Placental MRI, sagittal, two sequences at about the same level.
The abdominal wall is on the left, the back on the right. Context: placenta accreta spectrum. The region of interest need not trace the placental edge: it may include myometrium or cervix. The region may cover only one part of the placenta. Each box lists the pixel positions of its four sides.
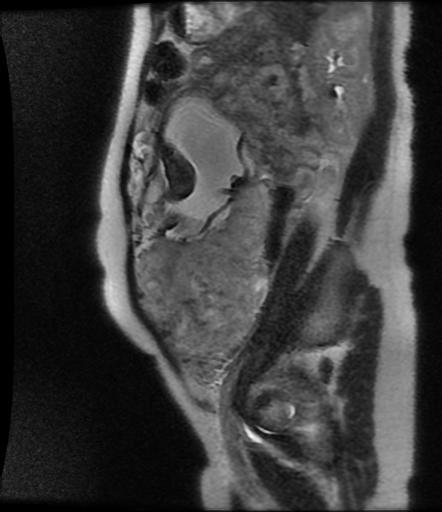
Image 1, single-shot turbo spin echo: placental region of interest, box left=132, top=181, right=269, bottom=379.
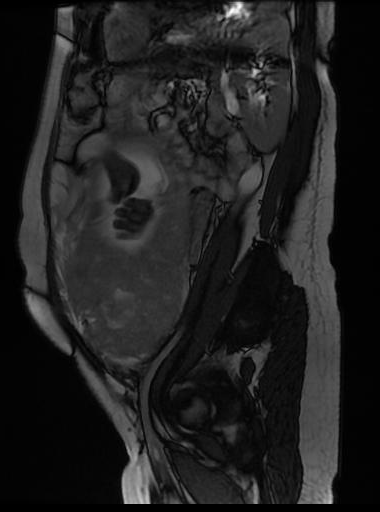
Image 2, balanced SSFP: region of interest, box left=69, top=181, right=187, bottom=356.